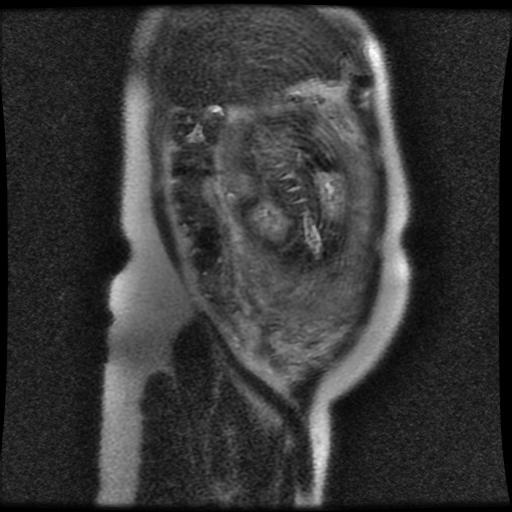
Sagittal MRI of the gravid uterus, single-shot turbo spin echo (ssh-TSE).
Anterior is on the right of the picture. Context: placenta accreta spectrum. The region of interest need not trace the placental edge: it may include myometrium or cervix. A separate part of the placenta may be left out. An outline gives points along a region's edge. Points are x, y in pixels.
Position of the region of interest for placenta accreta: outline (350, 137) (347, 247) (330, 274) (299, 277) (251, 246) (227, 244) (251, 324) (278, 364) (301, 365) (350, 328) (362, 294) (377, 204) (368, 167).
The region is at most about 35% as thick as it is long.